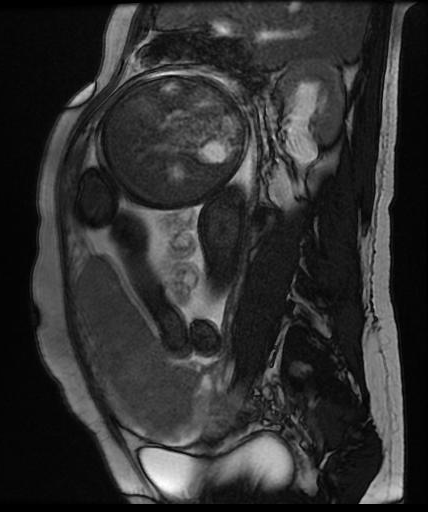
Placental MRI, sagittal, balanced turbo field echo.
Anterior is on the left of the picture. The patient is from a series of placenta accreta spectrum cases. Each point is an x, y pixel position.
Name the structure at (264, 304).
Iliopsoas muscle.
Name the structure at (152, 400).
Placenta.
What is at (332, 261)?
Paraspinal muscle.
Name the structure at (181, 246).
Umbilical cord.
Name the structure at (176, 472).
Maternal bladder.